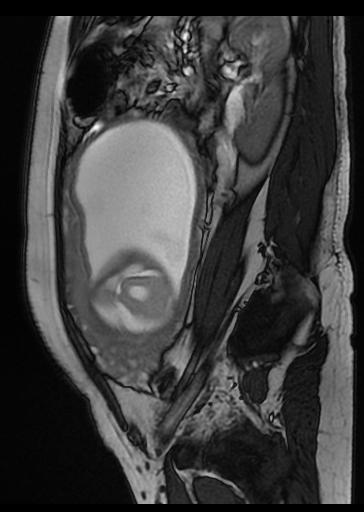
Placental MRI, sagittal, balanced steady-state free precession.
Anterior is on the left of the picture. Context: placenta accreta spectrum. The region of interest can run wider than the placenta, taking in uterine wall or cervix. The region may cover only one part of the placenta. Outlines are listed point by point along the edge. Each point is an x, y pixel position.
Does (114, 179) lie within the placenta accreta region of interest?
No, it is outside.
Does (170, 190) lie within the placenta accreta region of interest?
No, it is outside.
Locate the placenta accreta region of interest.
Placenta accreta region of interest: outline 64,203 72,204 79,227 79,248 84,269 84,303 93,327 119,341 140,341 167,331 184,311 176,330 156,357 151,373 145,379 122,383 105,373 75,322 65,281 62,237.